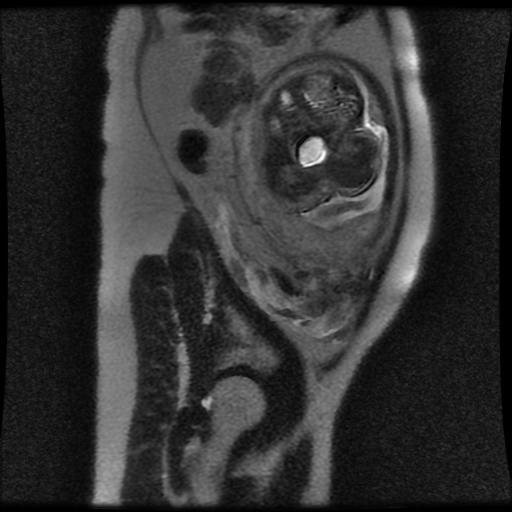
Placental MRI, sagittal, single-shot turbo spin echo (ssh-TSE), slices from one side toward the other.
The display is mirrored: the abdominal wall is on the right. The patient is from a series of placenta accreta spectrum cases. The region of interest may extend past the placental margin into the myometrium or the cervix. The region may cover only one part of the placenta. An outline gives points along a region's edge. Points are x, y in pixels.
Image 1: placental region of interest, outline 246,186 239,189 261,238 316,283 339,288 361,272 380,241 385,213 331,226 265,204.
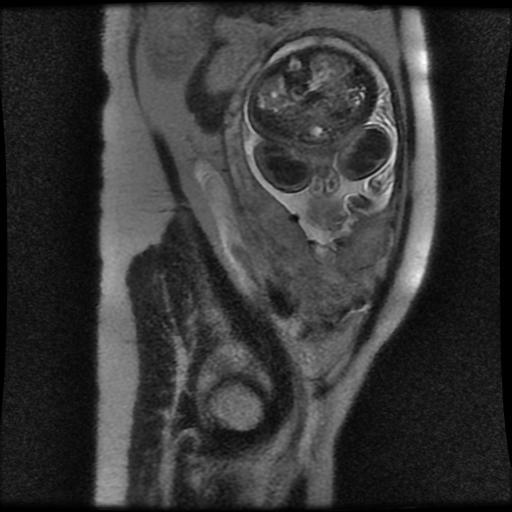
Image 2: region of interest, outline 236,104 226,148 239,215 255,253 284,284 299,318 326,327 371,301 386,272 398,210 363,220 335,253 316,257 298,222 248,176.
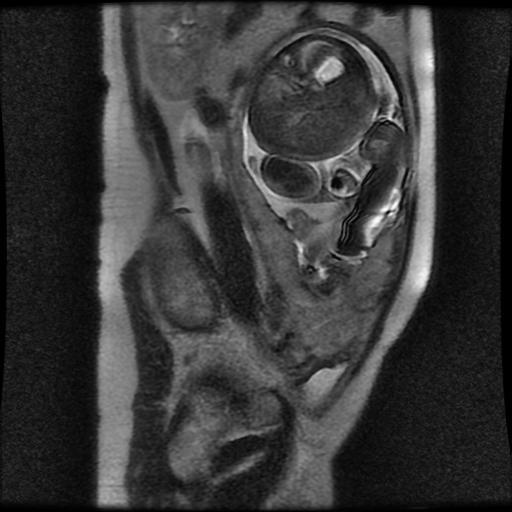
Image 3: region of interest, outline 236,158 228,165 269,278 270,301 262,317 262,357 276,376 287,379 343,360 363,348 384,305 402,252 402,211 389,232 371,241 340,286 323,294 306,293 296,277 291,238.
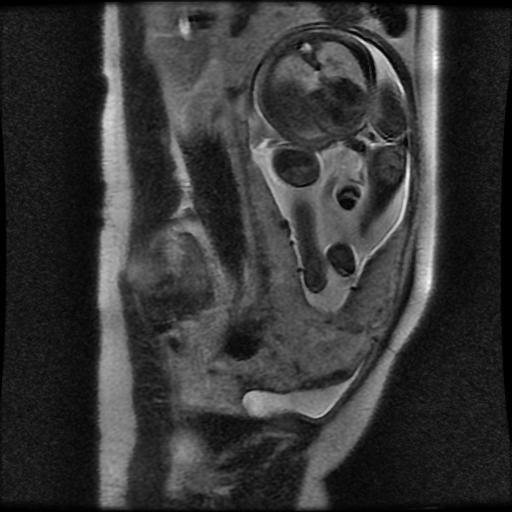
Image 4: region of interest, outline 242,164 261,268 266,337 257,356 234,364 234,380 244,392 284,394 320,388 350,376 384,323 397,288 408,216 367,263 354,295 342,309 320,313 306,303 299,289 292,242 268,189 253,167.
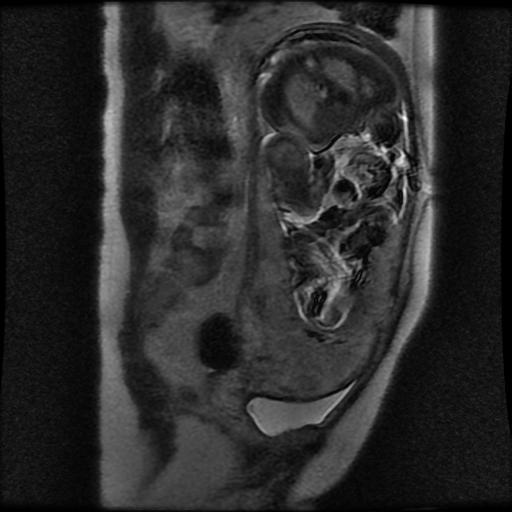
Image 5: region of interest, outline 255,153 236,307 242,360 208,378 211,405 244,407 253,394 311,400 349,384 370,357 407,245 407,214 385,245 370,253 365,283 344,325 308,327 294,315 291,273.
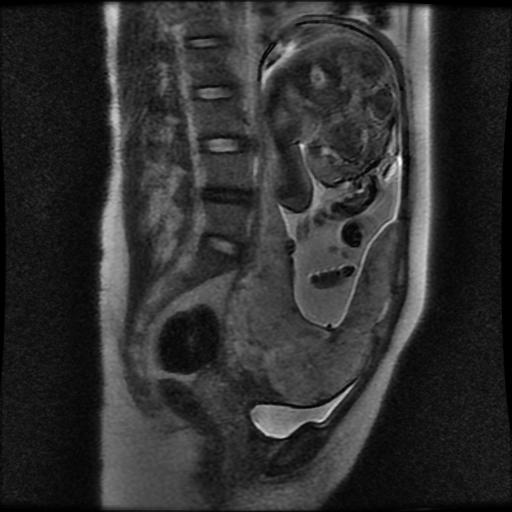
Image 6: region of interest, outline 257,122 261,158 249,248 231,290 220,363 203,377 205,404 224,425 262,403 321,404 363,370 384,332 404,237 399,222 373,242 343,321 328,329 309,323 295,302 287,239.
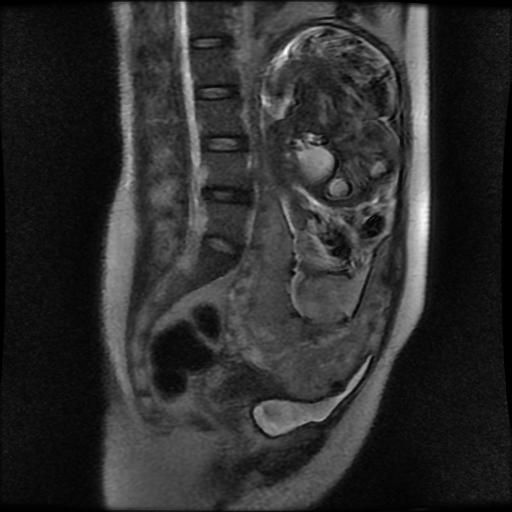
Image 7: region of interest, outline 259,183 254,236 229,288 227,350 198,385 216,416 277,399 326,397 351,380 384,332 392,232 377,246 357,312 349,320 305,321 286,289 291,233.
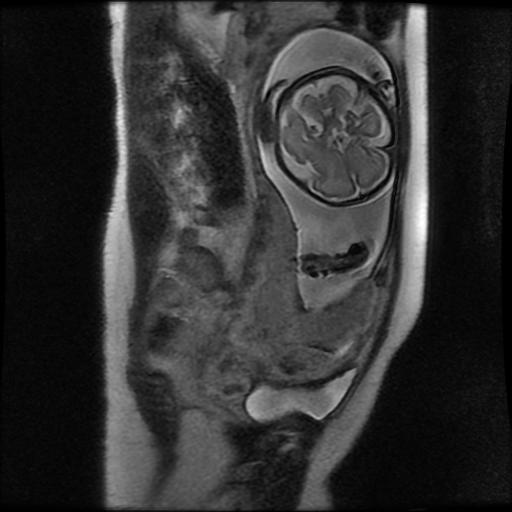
Image 8: region of interest, outline 264,178 256,179 258,221 242,286 200,370 201,391 218,398 237,399 260,383 320,386 362,363 390,288 386,258 341,304 303,309 295,278 295,222.
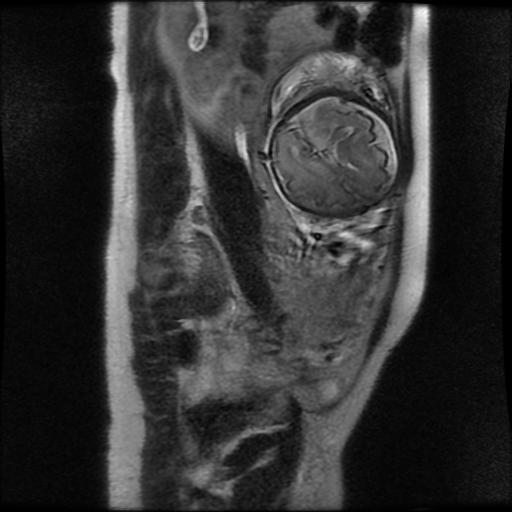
Image 9: region of interest, outline 255,163 265,262 274,297 284,311 286,330 296,349 328,355 340,351 357,332 371,303 393,207 373,250 357,261 331,262 303,238.
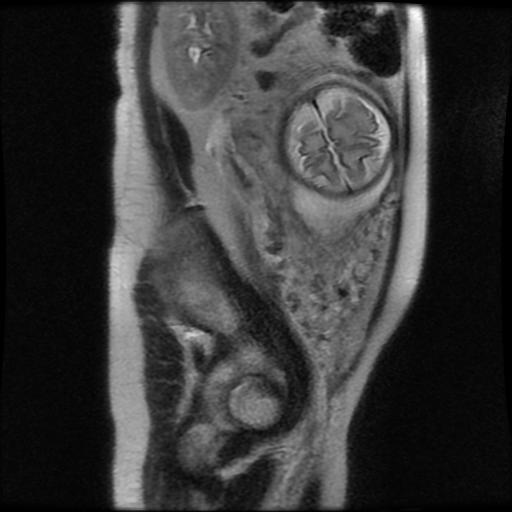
Image 10: region of interest, outline 259,114 234,125 249,180 251,235 278,298 308,336 328,339 340,332 351,306 380,265 397,206 399,173 378,208 335,243 320,241 292,209 279,175 270,125.